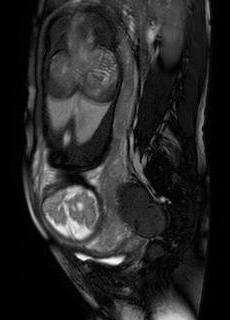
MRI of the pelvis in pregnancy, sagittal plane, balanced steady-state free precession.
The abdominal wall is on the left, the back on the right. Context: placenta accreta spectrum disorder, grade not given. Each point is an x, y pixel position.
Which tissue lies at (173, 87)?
Iliopsoas muscle.
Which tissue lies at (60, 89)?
Fetal trunk.
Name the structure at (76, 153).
Fetal limb.
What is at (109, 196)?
Placenta.
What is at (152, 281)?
Hip or thigh muscle.